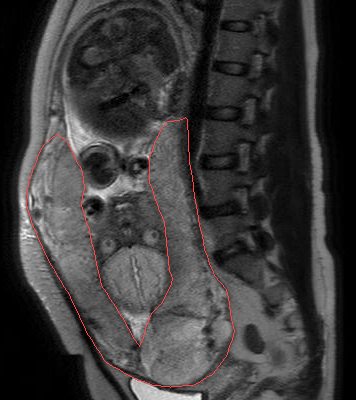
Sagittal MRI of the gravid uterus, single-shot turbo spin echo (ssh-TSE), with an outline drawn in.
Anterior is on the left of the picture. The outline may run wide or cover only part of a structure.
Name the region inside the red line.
The region of interest for placenta accreta. From top to bottom the region covers roughly 65% of the picture.